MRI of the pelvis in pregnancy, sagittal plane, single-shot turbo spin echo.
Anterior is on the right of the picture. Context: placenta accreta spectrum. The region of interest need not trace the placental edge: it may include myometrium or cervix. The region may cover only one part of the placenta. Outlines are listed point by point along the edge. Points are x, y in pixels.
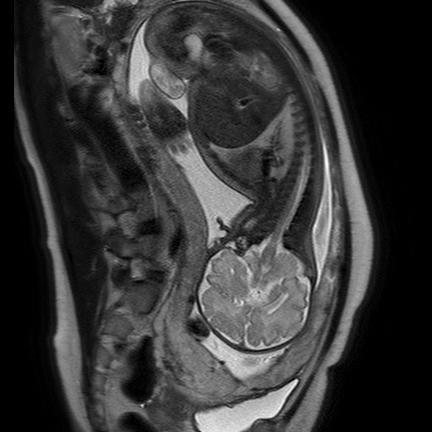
Position of the placenta accreta region of interest: outline (152, 136) (142, 143) (179, 213) (181, 238) (179, 263) (155, 316) (162, 372) (146, 409) (148, 416) (181, 421) (211, 406) (247, 399) (297, 375) (320, 342) (330, 314) (332, 286) (326, 273) (313, 320) (274, 368) (246, 380) (229, 373) (186, 327) (188, 307) (208, 242) (206, 219) (173, 159).
The region spans about 65% of the picture's height.